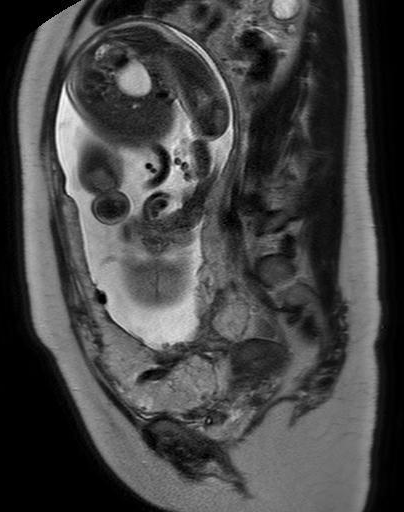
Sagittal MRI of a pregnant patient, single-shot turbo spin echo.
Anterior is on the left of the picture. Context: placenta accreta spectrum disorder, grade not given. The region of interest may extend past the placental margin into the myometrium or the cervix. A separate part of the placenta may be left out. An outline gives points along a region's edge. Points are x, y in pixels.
Position of the region of interest for placenta accreta: outline 237,151 229,192 264,305 288,342 286,367 267,395 228,417 146,419 117,394 98,364 61,220 63,198 80,219 87,271 106,317 144,348 184,350 202,335 205,215.
- The region takes up about 11% of the picture's area.